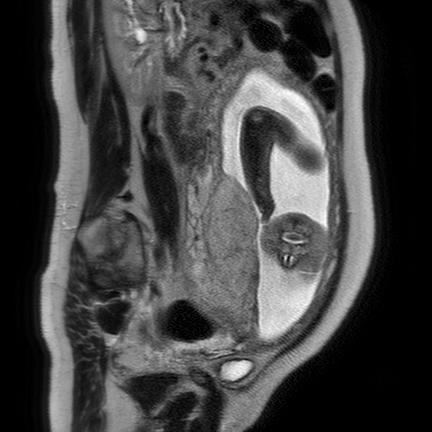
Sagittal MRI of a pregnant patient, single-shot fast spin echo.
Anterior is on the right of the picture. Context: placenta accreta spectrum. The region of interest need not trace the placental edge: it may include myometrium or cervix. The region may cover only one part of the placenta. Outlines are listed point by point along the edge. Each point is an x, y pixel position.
From top to bottom the region of interest for placenta accreta covers roughly 40% of the picture.
Position of the region of interest for placenta accreta: outline 203,173 186,192 189,300 239,337 255,337 253,209 235,182.